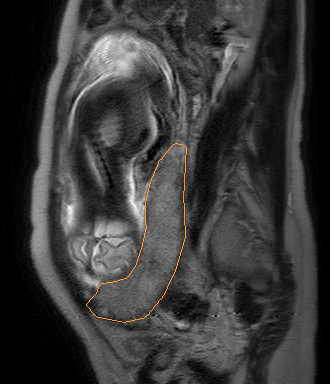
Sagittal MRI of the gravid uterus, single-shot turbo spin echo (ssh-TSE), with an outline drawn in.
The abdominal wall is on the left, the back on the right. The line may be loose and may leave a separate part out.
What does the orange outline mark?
The placental region of interest. It takes up about 5% of the picture's area.